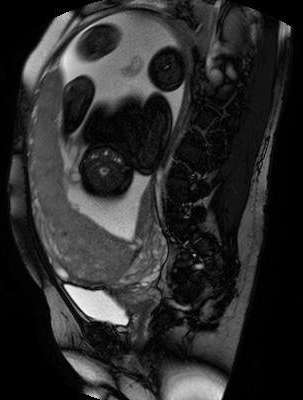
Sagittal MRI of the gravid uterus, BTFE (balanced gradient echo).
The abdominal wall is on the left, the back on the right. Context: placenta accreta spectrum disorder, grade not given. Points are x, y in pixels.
Amniotic fluid: (141, 38) and (120, 218).
Fetal limb: (171, 75) and (103, 131).
Placenta: (47, 88).
Paraspinal muscle: (236, 194).
Maternal bladder: (101, 307).